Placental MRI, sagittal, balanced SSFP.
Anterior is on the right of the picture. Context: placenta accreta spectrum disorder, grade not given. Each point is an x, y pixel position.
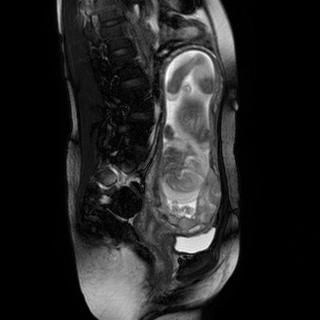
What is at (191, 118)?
Fetal trunk.
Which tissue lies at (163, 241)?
Cervix.
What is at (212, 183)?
Placenta.
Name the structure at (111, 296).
Subcutaneous fat.
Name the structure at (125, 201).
Rectum or sigmoid colon.